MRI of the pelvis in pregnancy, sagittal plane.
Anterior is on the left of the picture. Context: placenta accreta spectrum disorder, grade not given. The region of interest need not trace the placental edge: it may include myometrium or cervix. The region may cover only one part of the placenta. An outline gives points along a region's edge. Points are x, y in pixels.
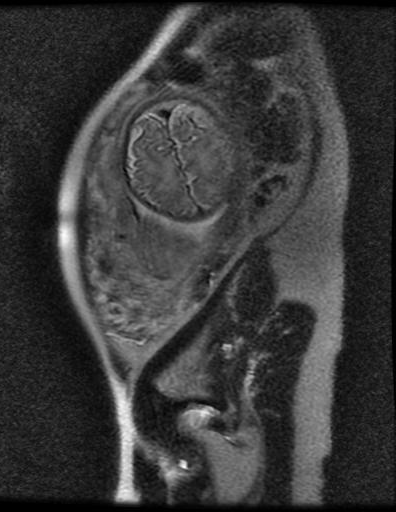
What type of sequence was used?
Single-shot fast spin echo.
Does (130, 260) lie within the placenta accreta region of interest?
Yes.
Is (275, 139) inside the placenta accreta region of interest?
No, it lies outside the region.
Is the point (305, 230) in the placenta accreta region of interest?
No.
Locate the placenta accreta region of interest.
Placenta accreta region of interest: outline (148, 88) (129, 109) (113, 164) (138, 218) (208, 249) (183, 312) (142, 337) (104, 310) (88, 270) (84, 213) (102, 130) (127, 96).